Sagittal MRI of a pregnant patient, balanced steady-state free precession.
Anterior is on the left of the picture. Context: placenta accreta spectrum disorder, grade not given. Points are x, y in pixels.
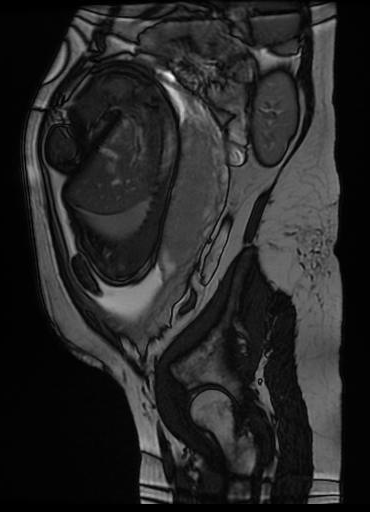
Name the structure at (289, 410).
Gluteal muscle.
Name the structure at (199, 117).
Placenta.
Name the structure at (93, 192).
Fetal trunk.
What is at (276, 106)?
Maternal kidney.
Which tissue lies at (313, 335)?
Subcutaneous fat.